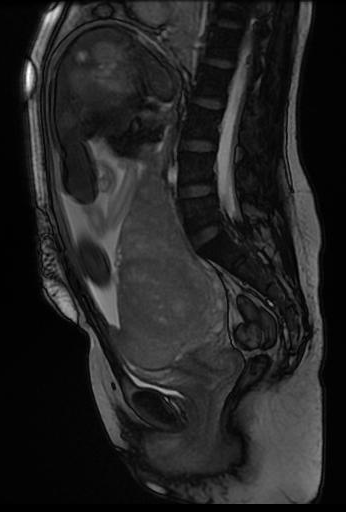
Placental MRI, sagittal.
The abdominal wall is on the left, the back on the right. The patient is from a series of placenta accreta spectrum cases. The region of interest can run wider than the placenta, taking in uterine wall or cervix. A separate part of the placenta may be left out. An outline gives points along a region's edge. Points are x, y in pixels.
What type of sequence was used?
Balanced turbo field echo.
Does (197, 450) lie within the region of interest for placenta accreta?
No, it is outside.
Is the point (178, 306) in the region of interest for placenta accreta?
Yes, it lies within the region.
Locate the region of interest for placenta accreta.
Region of interest for placenta accreta: outline (169, 149) (166, 170) (181, 224) (194, 252) (217, 270) (229, 345) (239, 353) (239, 376) (223, 397) (139, 377) (122, 361) (109, 331) (121, 330) (120, 231) (155, 157).